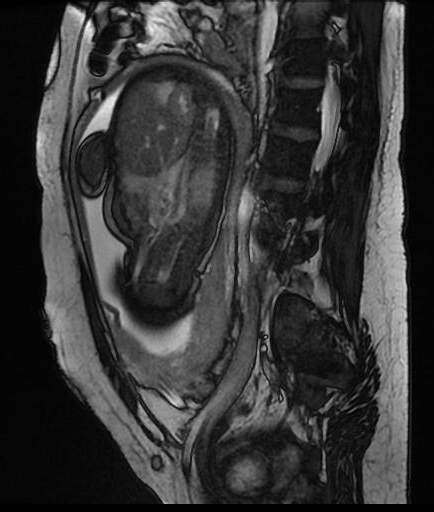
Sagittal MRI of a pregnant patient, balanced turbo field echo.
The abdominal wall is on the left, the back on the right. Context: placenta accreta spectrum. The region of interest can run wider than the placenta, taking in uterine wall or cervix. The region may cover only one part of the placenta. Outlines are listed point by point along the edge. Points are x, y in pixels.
- The placental region of interest spans about 60% of the picture's height.
Position of the placental region of interest: outline (225, 95) (233, 97) (252, 122) (252, 148) (244, 166) (235, 217) (236, 270) (231, 319) (214, 360) (199, 379) (174, 392) (140, 386) (125, 371) (113, 351) (106, 332) (106, 314) (115, 327) (157, 357) (180, 353) (191, 342) (194, 321) (228, 215) (238, 163) (238, 133).